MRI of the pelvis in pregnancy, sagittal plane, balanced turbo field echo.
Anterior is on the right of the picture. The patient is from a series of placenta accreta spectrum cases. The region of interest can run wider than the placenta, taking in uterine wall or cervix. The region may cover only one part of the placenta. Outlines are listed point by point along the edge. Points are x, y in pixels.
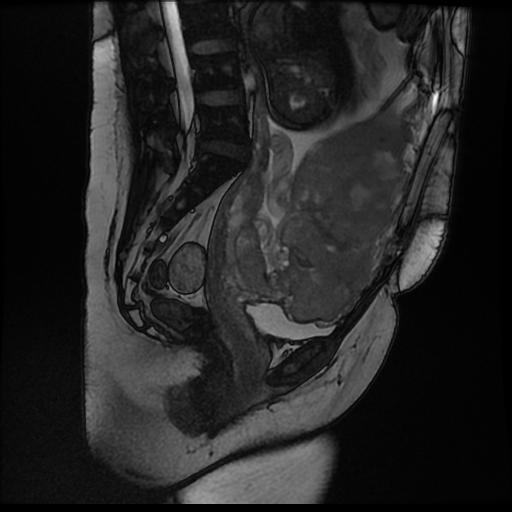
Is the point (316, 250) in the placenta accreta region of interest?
Yes, it is inside.
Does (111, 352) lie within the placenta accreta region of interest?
No, it lies outside the region.
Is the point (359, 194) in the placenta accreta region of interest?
Yes.
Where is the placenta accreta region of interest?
Placenta accreta region of interest: outline (400, 106) (314, 144) (278, 240) (271, 223) (254, 210) (264, 196) (269, 135) (264, 111) (256, 112) (253, 158) (225, 193) (211, 229) (211, 301) (222, 310) (276, 301) (292, 320) (324, 327) (346, 316) (388, 250) (428, 138).